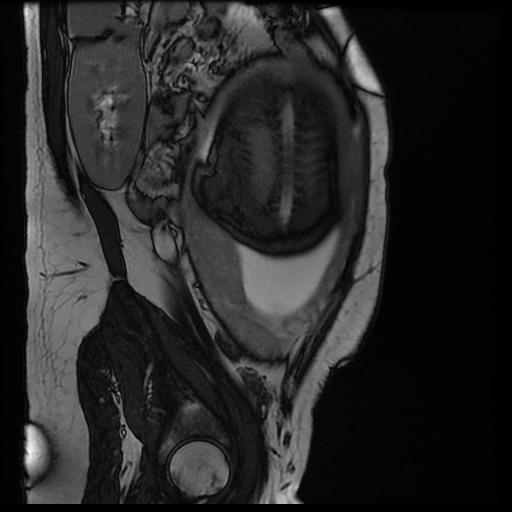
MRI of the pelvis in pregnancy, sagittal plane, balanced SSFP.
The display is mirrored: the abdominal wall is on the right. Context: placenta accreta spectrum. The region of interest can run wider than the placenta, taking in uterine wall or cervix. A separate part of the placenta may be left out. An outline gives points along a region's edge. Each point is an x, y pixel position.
{"region of interest for placenta accreta": "outline (189, 194) (190, 255) (215, 313) (255, 359) (284, 359) (299, 339) (301, 317) (276, 320) (254, 311) (243, 293) (236, 247)"}
The region takes up about 3% of the picture's area.